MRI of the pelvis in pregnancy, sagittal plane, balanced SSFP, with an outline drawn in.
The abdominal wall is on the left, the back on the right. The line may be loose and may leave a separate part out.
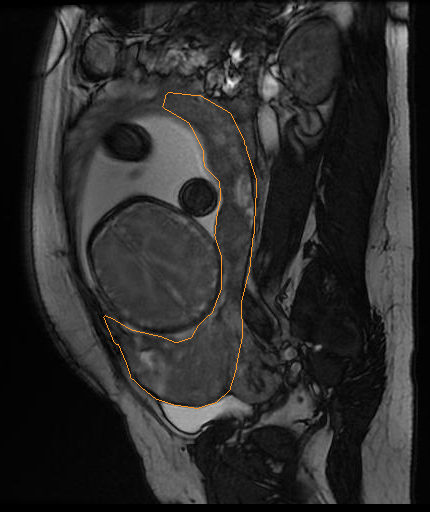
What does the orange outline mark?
The placenta accreta region of interest. It takes up about 7% of the picture's area. At its thickest the region measures about 20% of its long extent.